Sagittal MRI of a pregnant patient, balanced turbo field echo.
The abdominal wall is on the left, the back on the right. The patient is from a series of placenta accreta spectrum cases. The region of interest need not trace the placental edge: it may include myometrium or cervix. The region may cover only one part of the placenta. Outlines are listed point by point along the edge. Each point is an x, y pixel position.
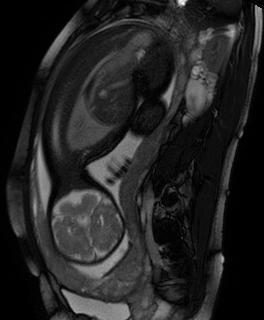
Placenta accreta region of interest: outline 170,110 169,131 135,201 151,267 155,309 149,315 137,316 127,301 106,301 62,285 49,272 33,227 39,208 54,253 85,277 100,280 116,267 129,245 128,221 119,198 122,181 140,144.
- From top to bottom the region covers roughly 65% of the picture.
- It takes up about 8% of the picture's area.